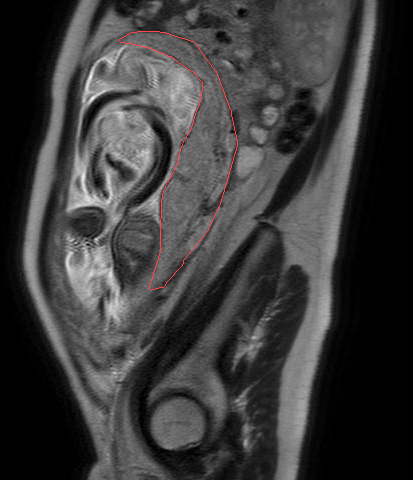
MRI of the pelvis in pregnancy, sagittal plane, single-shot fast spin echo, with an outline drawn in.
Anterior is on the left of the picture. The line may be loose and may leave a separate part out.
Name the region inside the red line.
The region of interest for placenta accreta. It spans about 55% of the picture's height.